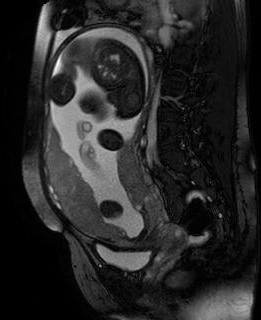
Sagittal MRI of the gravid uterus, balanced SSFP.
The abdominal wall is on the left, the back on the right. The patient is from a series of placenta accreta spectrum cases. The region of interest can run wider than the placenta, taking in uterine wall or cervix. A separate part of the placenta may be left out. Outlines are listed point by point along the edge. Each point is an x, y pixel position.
The placental region of interest fills about 9% of the picture.
Position of the placental region of interest: outline 145,124 145,163 148,172 163,199 167,220 182,228 188,237 185,246 173,250 119,248 79,231 51,199 43,171 46,135 49,127 52,127 59,140 58,148 67,154 82,180 92,189 90,194 101,220 109,225 116,225 128,238 136,238 143,229 144,218 133,205 127,189 120,181 117,157 125,141 130,140.